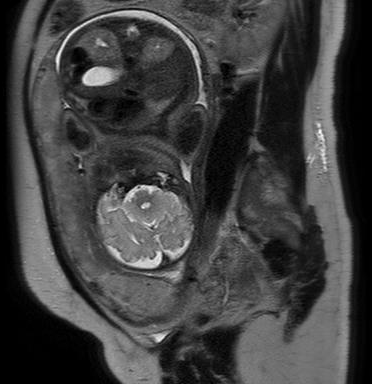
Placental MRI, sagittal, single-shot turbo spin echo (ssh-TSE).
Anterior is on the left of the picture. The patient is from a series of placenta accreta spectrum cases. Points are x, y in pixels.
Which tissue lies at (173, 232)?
Fetal brain.
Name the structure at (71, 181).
Placenta.
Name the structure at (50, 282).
Subcutaneous fat.
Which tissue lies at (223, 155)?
Iliopsoas muscle.
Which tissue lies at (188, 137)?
Fetal limb.